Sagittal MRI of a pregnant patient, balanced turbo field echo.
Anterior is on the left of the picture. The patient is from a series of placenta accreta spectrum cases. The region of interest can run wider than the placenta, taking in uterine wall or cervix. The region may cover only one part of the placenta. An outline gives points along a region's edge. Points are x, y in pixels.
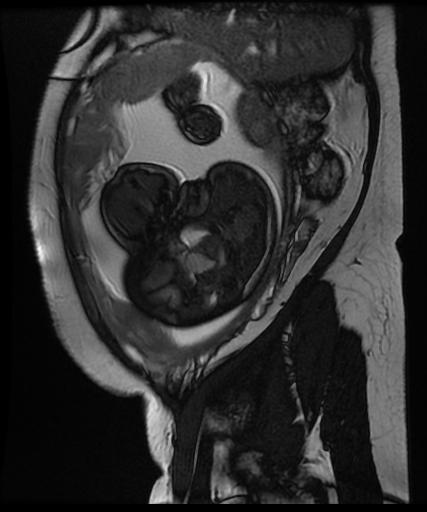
The region of interest for placenta accreta is at most about 15% as thick as it is long. From top to bottom the region covers roughly 65% of the picture.
Region of interest for placenta accreta: outline 159,39 201,44 214,60 189,64 162,90 138,101 114,103 123,155 110,147 86,171 76,206 89,261 106,294 183,350 184,360 170,375 155,375 129,360 105,327 71,250 60,189 62,136 77,93 123,54.